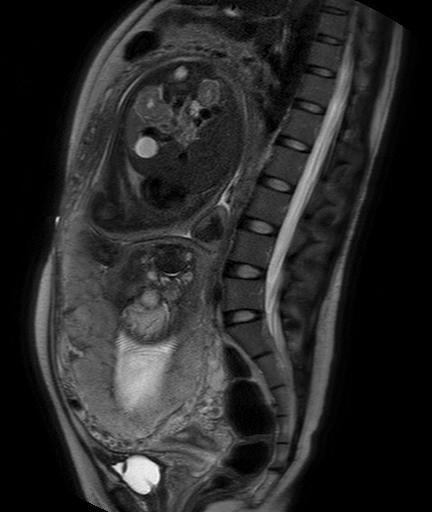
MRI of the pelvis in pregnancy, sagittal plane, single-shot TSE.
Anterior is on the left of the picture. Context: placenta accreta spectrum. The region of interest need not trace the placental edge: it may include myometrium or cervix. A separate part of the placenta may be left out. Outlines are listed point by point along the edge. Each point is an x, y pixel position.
Position of the region of interest for placenta accreta: outline (71, 229) (100, 264) (103, 289) (114, 312) (114, 391) (120, 409) (139, 409) (156, 398) (201, 307) (204, 311) (209, 321) (214, 389) (233, 433) (218, 461) (201, 470) (117, 449) (94, 436) (66, 394) (55, 348) (62, 300) (62, 248) (65, 233).
The region takes up about 9% of the picture's area. From top to bottom the region covers roughly 45% of the picture.